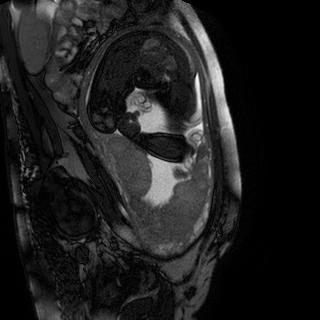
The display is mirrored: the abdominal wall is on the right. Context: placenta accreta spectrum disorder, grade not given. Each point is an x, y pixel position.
Sagittal MRI of a pregnant patient, balanced turbo field echo.
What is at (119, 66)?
Fetal trunk.
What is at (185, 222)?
Placenta.
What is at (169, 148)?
Fetal limb.
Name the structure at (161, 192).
Amniotic fluid.
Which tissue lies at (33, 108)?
Iliopsoas muscle.